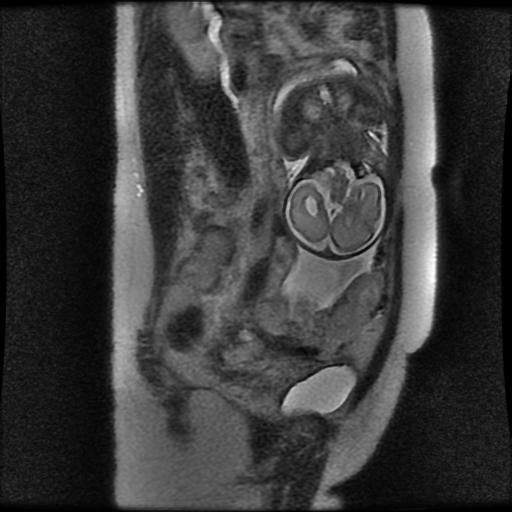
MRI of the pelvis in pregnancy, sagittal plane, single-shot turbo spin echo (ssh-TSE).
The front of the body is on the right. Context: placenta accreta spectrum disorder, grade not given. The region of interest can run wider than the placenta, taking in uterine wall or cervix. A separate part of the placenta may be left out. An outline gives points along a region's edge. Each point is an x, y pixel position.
The placenta accreta region of interest takes up about 4% of the picture's area. It spans about 30% of the picture's height.
Placenta accreta region of interest: outline 276,234 254,305 228,327 225,339 231,376 260,386 294,378 351,343 376,319 383,290 374,272 366,272 325,307 299,299 292,315 279,279 294,247 288,236.